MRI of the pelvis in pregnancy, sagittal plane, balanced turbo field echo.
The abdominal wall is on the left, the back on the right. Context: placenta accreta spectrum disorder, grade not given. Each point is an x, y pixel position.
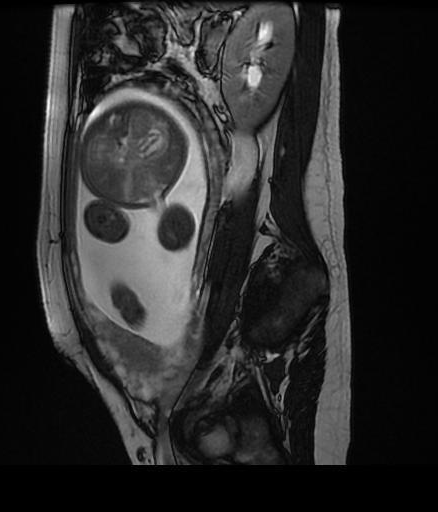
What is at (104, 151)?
Fetal brain.
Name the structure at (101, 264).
Amniotic fluid.
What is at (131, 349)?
Placenta.
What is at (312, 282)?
Gluteal muscle.
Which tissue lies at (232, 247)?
Iliopsoas muscle.